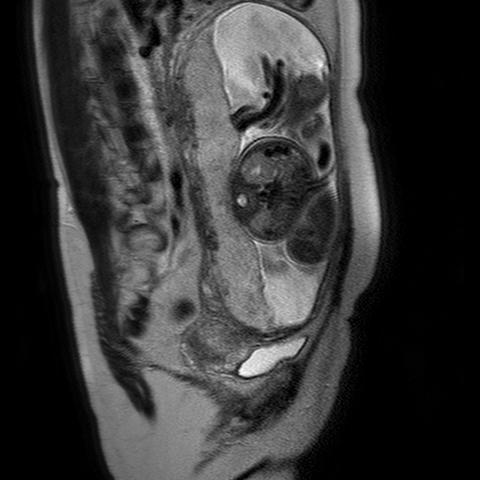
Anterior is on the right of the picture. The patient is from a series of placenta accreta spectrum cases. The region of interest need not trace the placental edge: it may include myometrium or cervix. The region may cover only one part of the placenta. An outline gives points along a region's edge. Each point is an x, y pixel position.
Sagittal MRI of a pregnant patient, single-shot fast spin echo.
Position of the placental region of interest: outline 208,16 182,39 173,75 177,123 205,257 204,310 197,319 189,320 185,349 194,365 230,367 269,332 271,314 263,301 252,243 221,206 237,135 229,124 229,106 209,36.
Measurements: At its thickest the region measures about 20% of its long extent.